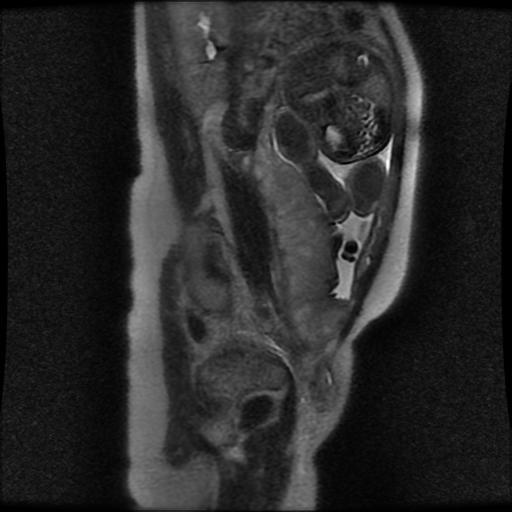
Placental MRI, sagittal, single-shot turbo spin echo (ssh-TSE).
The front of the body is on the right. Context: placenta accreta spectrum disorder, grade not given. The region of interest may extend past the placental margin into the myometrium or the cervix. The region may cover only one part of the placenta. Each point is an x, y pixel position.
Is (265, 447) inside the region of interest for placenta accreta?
No, it is outside.
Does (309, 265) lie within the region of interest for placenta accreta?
Yes, it lies within the region.